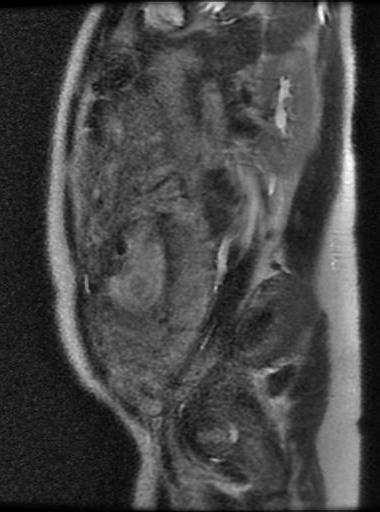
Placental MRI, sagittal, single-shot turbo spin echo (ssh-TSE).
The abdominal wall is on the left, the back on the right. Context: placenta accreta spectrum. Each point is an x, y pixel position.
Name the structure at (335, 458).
Subcutaneous fat.
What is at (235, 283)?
Iliopsoas muscle.
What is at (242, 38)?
Maternal bowel.
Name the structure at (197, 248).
Placenta.